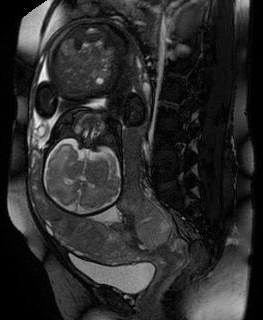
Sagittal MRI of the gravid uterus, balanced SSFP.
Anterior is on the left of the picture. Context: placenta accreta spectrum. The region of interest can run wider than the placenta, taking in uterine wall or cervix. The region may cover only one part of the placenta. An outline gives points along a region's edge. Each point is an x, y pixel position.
The placenta accreta region of interest spans about 45% of the picture's height.
{"placenta accreta region of interest": "outline 129,128 145,130 139,144 150,192 174,218 185,240 184,260 171,270 150,259 121,264 86,259 52,238 31,204 28,170 31,153 37,148 41,190 58,211 109,229 124,223 124,214 117,207 127,186 124,132"}